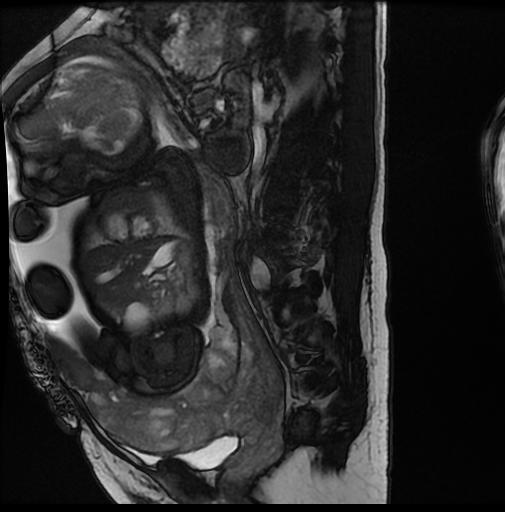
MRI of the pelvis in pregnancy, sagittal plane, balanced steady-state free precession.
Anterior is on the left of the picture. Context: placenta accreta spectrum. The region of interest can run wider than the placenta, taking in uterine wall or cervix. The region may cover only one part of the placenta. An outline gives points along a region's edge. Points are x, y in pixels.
Position of the placental region of interest: outline (216, 183) (231, 220) (235, 274) (282, 385) (276, 428) (273, 434) (221, 437) (188, 451) (151, 454) (116, 439) (91, 418) (52, 370) (43, 330) (109, 388) (142, 398) (180, 397) (206, 357) (218, 321).
The region spans about 55% of the picture's height.